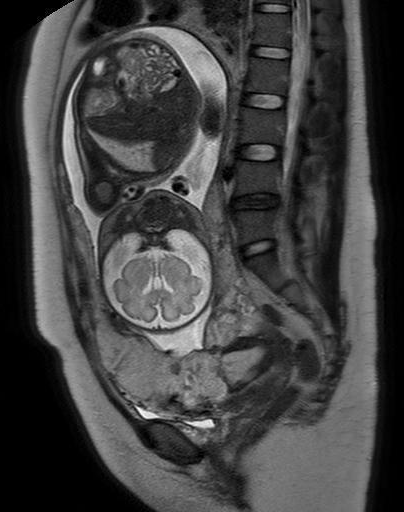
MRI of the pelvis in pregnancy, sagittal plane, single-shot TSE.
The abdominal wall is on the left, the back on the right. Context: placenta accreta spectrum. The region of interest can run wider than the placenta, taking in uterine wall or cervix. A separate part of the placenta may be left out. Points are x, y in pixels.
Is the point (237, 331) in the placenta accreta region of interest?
Yes, it lies within the region.
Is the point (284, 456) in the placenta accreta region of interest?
No, it is outside.